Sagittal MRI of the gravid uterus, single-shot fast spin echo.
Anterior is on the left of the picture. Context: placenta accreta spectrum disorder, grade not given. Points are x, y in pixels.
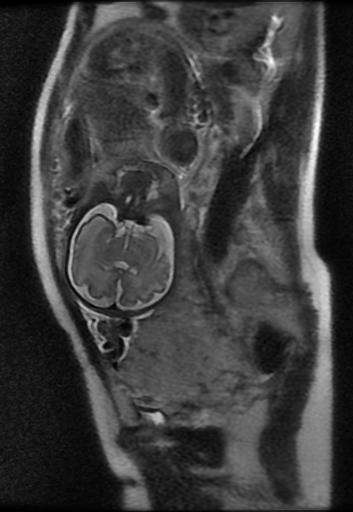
Paraspinal muscle: (280, 197).
Fetal brain: (98, 285).
Gluteal muscle: (291, 371).
Placenta: (166, 381).
Subcutaneous fat: (309, 440).
Hip or thigh muscle: (198, 447).